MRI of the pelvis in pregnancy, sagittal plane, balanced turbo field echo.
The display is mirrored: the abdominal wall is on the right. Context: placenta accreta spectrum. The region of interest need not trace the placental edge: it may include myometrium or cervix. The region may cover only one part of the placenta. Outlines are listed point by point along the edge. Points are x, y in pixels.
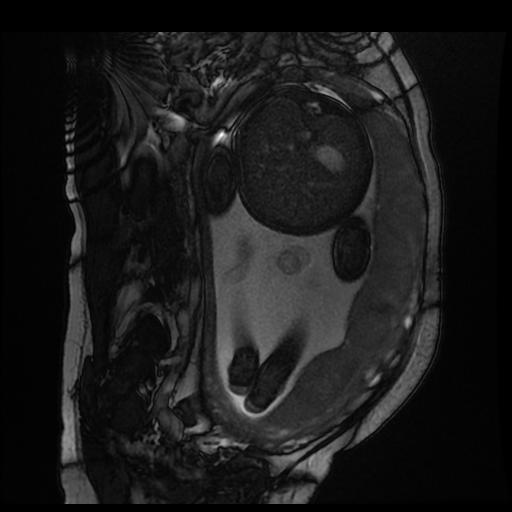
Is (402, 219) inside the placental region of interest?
Yes.
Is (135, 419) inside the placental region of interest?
No.
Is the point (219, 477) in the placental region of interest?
No, it lies outside the region.
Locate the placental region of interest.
Placental region of interest: outline (382, 112) (363, 112) (377, 156) (373, 261) (350, 310) (346, 340) (304, 368) (269, 412) (216, 426) (275, 455) (303, 446) (343, 419) (411, 329) (422, 289) (427, 196) (404, 119).